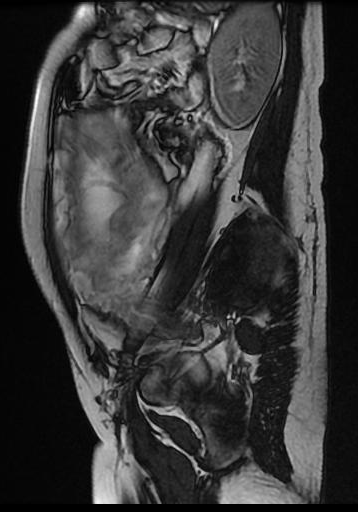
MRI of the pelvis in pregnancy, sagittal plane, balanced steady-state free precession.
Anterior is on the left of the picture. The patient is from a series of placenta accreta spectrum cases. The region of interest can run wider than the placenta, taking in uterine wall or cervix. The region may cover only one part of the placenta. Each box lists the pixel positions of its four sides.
Region of interest for placenta accreta: box left=52, top=113, right=167, bottom=325.
The region takes up about 8% of the picture's area. From top to bottom the region covers roughly 40% of the picture.